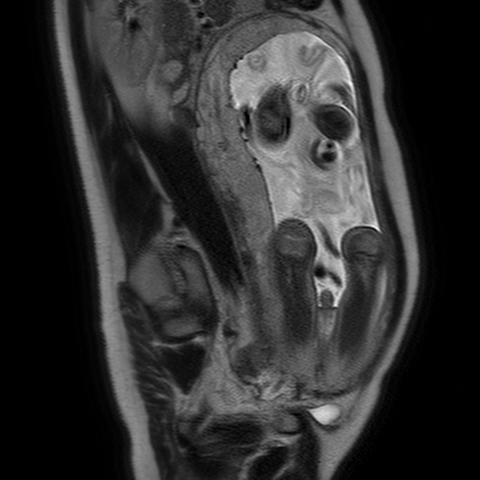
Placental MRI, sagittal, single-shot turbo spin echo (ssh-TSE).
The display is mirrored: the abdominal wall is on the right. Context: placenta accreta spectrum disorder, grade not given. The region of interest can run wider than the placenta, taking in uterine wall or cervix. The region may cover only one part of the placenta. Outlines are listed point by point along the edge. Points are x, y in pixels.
- The placenta accreta region of interest is at most about 15% as thick as it is long.
Placenta accreta region of interest: outline (282, 10) (258, 13) (230, 25) (205, 57) (197, 87) (201, 158) (243, 254) (258, 335) (279, 357) (279, 300) (268, 264) (268, 200) (228, 99) (226, 77) (235, 59) (254, 42) (287, 28) (315, 28) (309, 21).